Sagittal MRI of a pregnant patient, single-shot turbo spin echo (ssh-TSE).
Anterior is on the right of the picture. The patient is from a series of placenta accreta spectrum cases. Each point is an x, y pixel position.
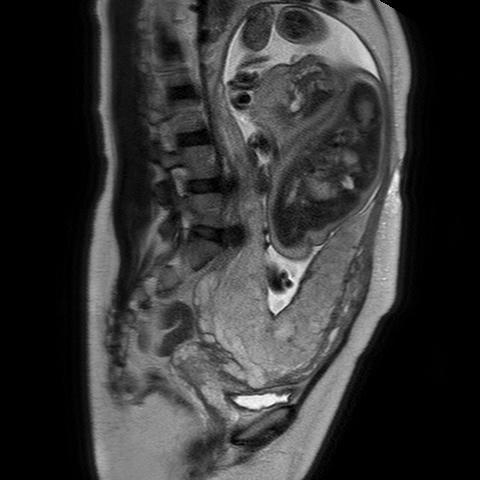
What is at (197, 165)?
Maternal vertebral body.
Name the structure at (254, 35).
Fetal limb.
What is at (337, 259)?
Placenta.
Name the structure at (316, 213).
Fetal trunk.